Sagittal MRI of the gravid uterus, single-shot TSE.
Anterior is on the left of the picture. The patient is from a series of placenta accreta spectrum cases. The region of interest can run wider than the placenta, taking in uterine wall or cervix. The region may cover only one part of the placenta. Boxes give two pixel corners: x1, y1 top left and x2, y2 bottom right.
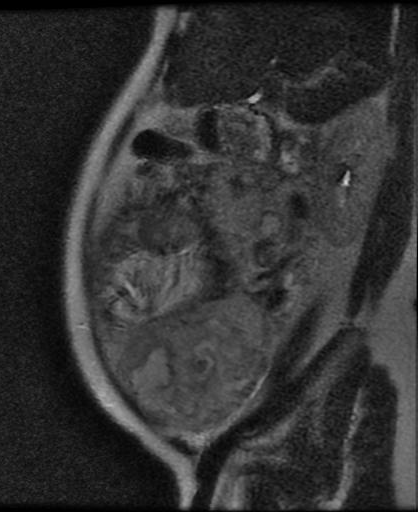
Position of the region of interest for placenta accreta: box x1=94 y1=300 x2=276 y2=428.
- The region spans about 25% of the picture's height.
- It takes up about 7% of the picture's area.